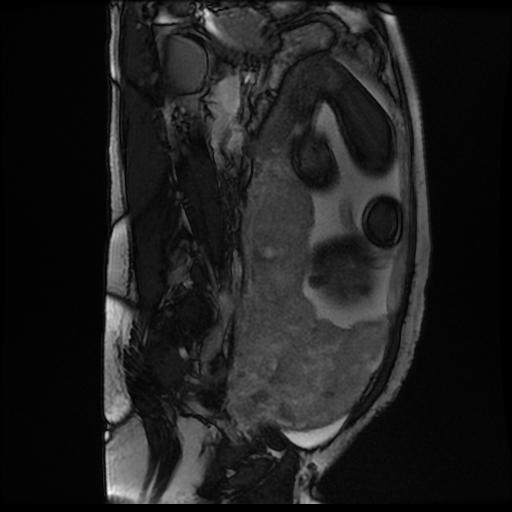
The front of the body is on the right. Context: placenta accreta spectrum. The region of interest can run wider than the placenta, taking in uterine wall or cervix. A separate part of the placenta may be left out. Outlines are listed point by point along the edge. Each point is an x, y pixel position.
Placental MRI, sagittal, balanced turbo field echo.
{"region of interest for placenta accreta": "outline 265,126 243,246 245,286 228,410 243,424 317,430 357,397 385,348 391,314 344,326 319,315 301,284 307,194"}
The region fills about 9% of the picture.